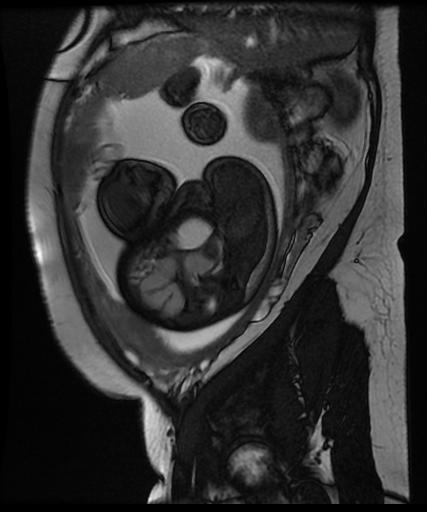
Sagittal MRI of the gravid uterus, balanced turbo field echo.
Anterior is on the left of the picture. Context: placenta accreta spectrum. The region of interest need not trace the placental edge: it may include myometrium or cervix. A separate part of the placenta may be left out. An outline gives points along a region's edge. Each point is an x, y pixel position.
From top to bottom the region of interest for placenta accreta covers roughly 70% of the picture. It fills about 6% of the picture.
{"region of interest for placenta accreta": "outline (171, 31) (196, 31) (189, 33) (207, 35) (225, 51) (227, 58) (212, 54) (193, 55) (175, 73) (139, 96) (117, 98) (104, 95) (79, 172) (75, 208) (84, 254) (102, 285) (109, 306) (135, 316) (167, 349) (190, 358) (186, 371) (173, 389) (162, 390) (141, 373) (111, 340) (85, 294) (69, 241) (60, 180) (60, 152) (61, 122) (75, 93) (94, 67) (128, 44)"}